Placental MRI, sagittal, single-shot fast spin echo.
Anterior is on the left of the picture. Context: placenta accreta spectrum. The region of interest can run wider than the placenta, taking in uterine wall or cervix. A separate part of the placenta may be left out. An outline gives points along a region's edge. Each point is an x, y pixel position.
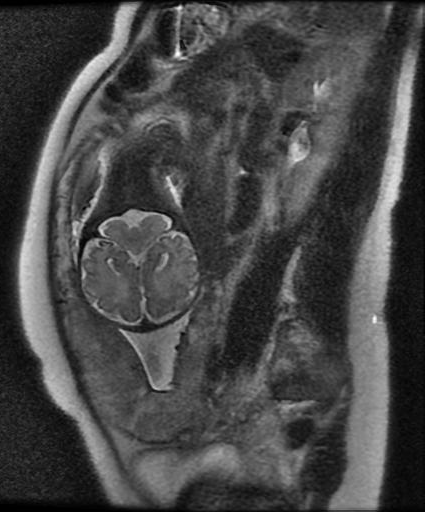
{"placenta accreta region of interest": "outline 65,267 71,271 76,292 124,336 150,388 160,392 174,389 189,324 212,290 214,323 205,349 209,412 200,426 165,440 142,441 112,425 85,389 67,341 62,293"}
The region takes up about 6% of the picture's area.